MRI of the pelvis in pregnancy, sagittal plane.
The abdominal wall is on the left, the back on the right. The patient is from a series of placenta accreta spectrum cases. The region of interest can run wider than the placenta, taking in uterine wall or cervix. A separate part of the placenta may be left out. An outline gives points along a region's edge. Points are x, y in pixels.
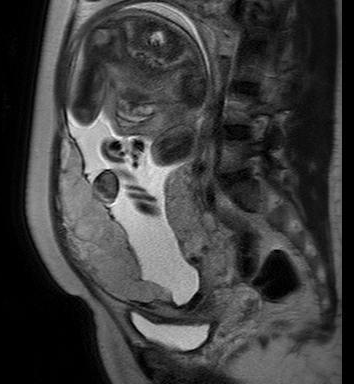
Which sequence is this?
Single-shot turbo spin echo.
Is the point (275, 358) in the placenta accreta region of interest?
No, it lies outside the region.
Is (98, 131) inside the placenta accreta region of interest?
No.
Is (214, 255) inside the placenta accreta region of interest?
Yes, it lies within the region.
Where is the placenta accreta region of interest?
Placenta accreta region of interest: outline 66,134 82,157 81,173 92,194 123,230 138,279 163,288 176,305 191,299 201,273 186,261 167,217 166,179 202,161 207,210 230,229 236,281 255,291 252,310 230,321 188,321 119,300 99,285 70,257 60,228 56,184.